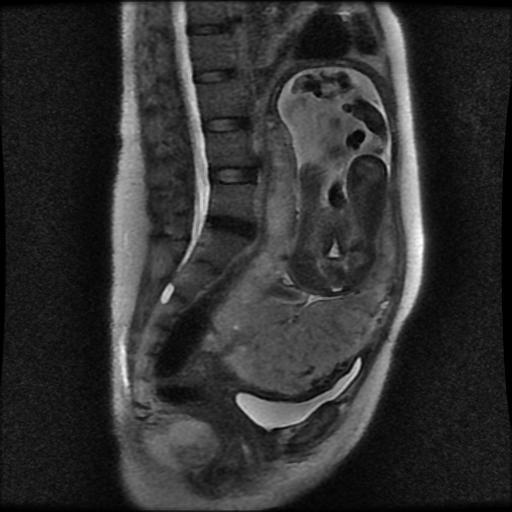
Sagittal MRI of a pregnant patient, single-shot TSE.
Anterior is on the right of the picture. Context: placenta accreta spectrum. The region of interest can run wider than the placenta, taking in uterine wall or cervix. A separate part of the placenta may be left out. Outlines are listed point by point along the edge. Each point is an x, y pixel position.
From top to bottom the region of interest for placenta accreta covers roughly 55% of the picture. It fills about 9% of the picture.
Position of the region of interest for placenta accreta: outline 271,116 258,250 211,317 202,347 222,388 301,398 342,375 382,318 398,263 395,217 392,195 363,279 346,295 305,305 306,296 286,276 295,241 295,162 286,132.